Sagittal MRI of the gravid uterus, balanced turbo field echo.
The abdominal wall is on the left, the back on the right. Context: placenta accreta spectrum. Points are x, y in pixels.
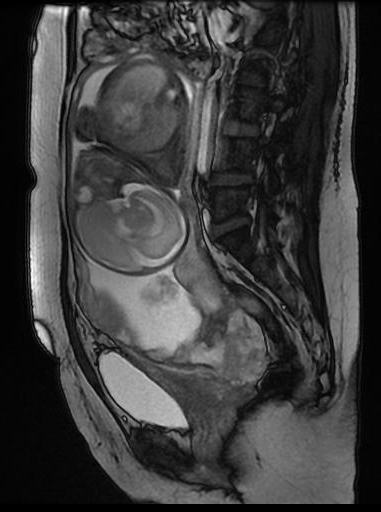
{"maternal vertebral body": "(253, 79)", "fetal brain": "(97, 224) and (166, 229)", "subcutaneous fat": "(334, 249)", "pubic bone": "(169, 460)"}